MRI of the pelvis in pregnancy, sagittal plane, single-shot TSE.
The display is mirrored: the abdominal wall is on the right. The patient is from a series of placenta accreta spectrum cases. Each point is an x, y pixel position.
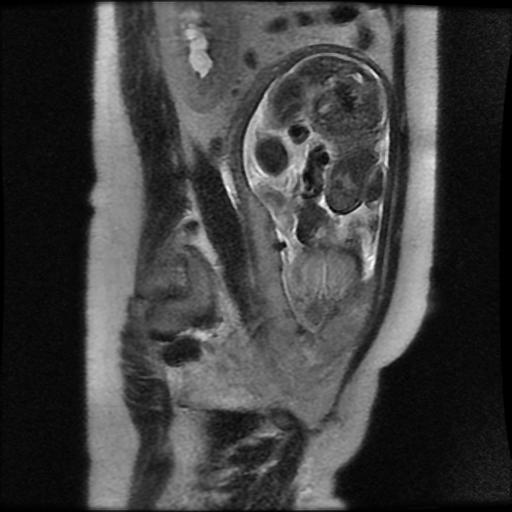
Position of the maternal kidney: (170, 31).
Position of the paraspinal muscle: (152, 113).
Position of the subcutaneous fat: (119, 160), (120, 209), (114, 268) and (115, 440).
Position of the placenta: (297, 333).
Position of the hip or thigh muscle: (248, 457).